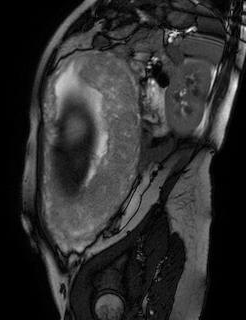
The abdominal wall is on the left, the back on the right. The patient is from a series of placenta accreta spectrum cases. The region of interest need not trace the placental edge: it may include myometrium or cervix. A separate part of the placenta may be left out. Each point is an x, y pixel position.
Sagittal MRI of the gravid uterus.
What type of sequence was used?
Balanced turbo field echo.
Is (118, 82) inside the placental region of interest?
Yes, it is inside.
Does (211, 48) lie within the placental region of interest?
No.
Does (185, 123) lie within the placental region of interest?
No.